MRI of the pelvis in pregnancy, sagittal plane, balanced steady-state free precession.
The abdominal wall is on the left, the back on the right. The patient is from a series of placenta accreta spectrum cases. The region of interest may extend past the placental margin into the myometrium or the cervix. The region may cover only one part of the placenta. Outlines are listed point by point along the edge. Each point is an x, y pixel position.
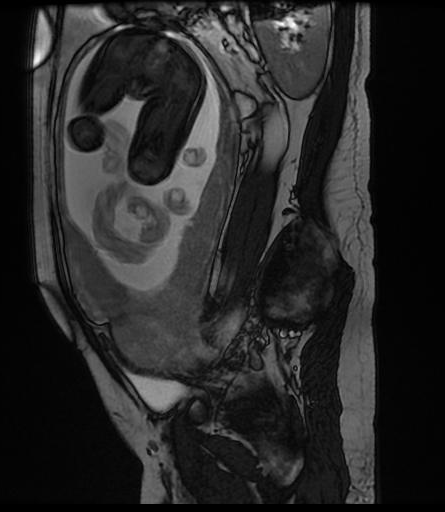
The placenta accreta region of interest spans about 45% of the picture's height. It takes up about 7% of the picture's area.
Placenta accreta region of interest: outline 236,142 234,183 211,257 203,320 206,333 222,347 221,355 215,367 187,378 157,379 138,374 119,354 110,322 93,322 81,307 67,265 61,211 117,283 155,289 168,282 180,266 185,234 202,194 222,152.